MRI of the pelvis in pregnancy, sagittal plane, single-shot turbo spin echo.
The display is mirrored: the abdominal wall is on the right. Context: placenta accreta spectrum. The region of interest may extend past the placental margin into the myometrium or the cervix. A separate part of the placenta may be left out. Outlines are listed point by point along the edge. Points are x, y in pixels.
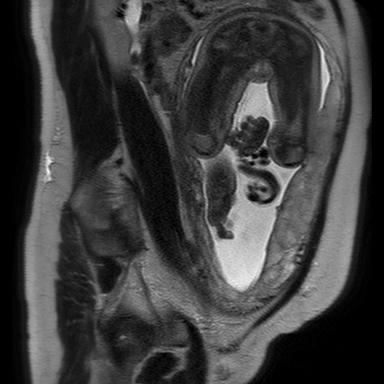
Placental region of interest: outline 320,34 317,35 325,48 331,77 321,113 318,153 303,165 284,199 263,273 244,292 225,283 225,291 246,311 263,306 299,265 312,234 343,124 345,89 340,68 333,51.
Measurements: The region fills about 5% of the picture.